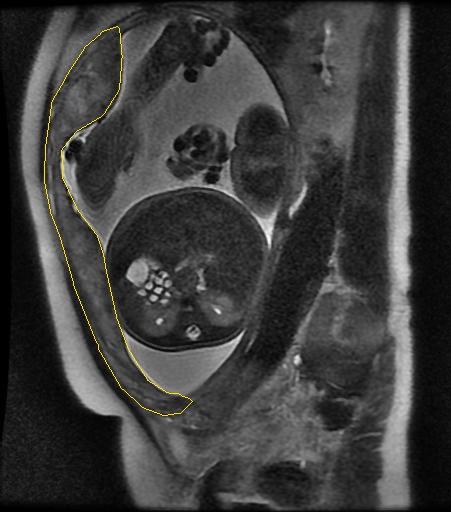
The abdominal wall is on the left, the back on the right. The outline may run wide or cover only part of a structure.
MRI of the pelvis in pregnancy, sagittal plane, single-shot turbo spin echo (ssh-TSE), with an outline drawn in.
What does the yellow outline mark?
The region of interest for placenta accreta. It spans about 75% of the picture's height. It fills about 5% of the picture.